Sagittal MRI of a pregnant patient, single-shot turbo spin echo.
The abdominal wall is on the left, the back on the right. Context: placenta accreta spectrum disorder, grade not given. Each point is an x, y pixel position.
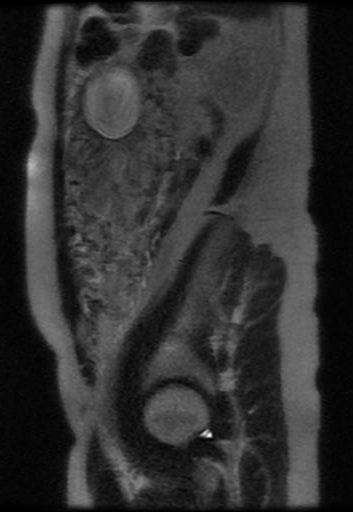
Position of the maternal bowel: (195, 32).
Position of the maternal liver: (266, 46).
Position of the placenta: (150, 147) and (99, 280).
Position of the gluteal muscle: (265, 425).